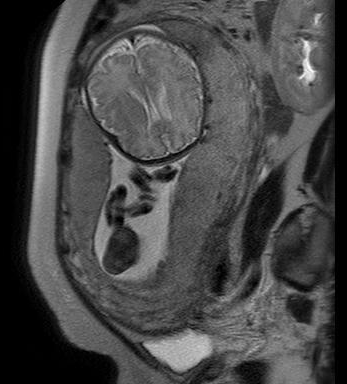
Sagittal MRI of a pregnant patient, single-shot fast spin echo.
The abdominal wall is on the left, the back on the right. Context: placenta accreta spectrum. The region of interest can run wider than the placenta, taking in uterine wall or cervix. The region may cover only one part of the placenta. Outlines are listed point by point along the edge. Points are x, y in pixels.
Position of the placental region of interest: outline 158,16 202,24 239,52 257,88 261,128 248,190 228,227 209,293 198,316 181,327 170,327 163,281 172,252 182,169 206,135 212,108 209,74 196,48 157,24.
- The region takes up about 12% of the picture's area.
- It is at most about 20% as thick as it is long.